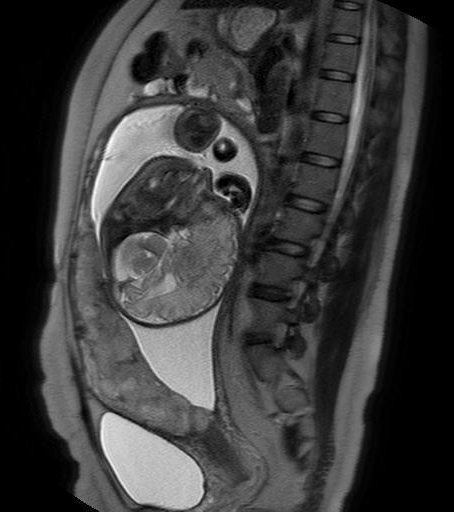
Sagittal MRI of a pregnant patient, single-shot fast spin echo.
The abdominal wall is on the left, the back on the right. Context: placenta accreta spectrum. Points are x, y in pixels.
Maternal bowel: (156, 46).
Placenta: (108, 325).
Amniotic fluid: (178, 373).
Rectum or sigmoid colon: (266, 430).
Cervix: (211, 443).
Maternal bladder: (146, 467).